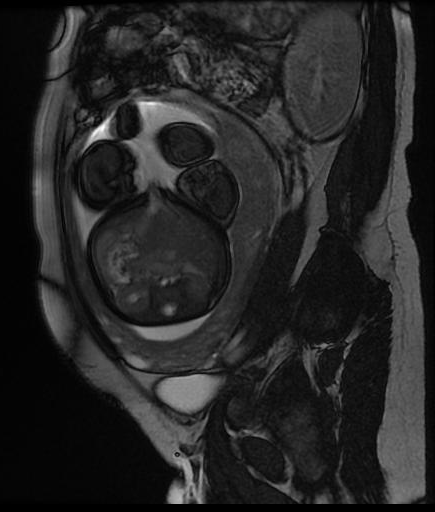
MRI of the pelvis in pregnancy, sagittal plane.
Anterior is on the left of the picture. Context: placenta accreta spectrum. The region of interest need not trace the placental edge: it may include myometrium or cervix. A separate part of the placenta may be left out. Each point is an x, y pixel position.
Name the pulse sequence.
Balanced turbo field echo.
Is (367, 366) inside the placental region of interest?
No.
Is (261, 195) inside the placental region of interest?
Yes, it is inside.